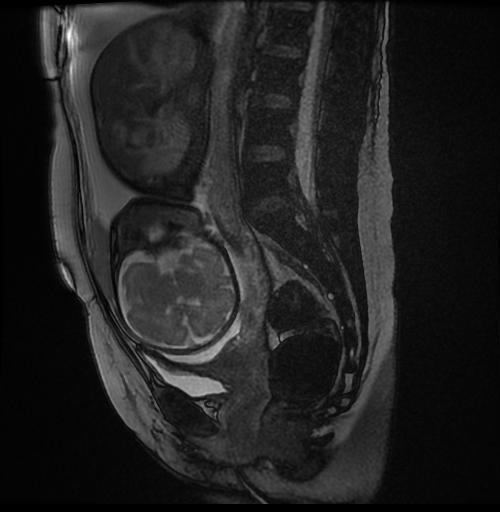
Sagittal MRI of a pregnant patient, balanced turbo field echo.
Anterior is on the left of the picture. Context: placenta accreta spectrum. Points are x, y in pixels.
{"fetal trunk": "(172, 56)", "maternal vertebral body": "(273, 130)", "myometrium": "(249, 267)", "fetal brain": "(164, 328)", "cervix": "(234, 365)", "subcutaneous fat": "(356, 461)"}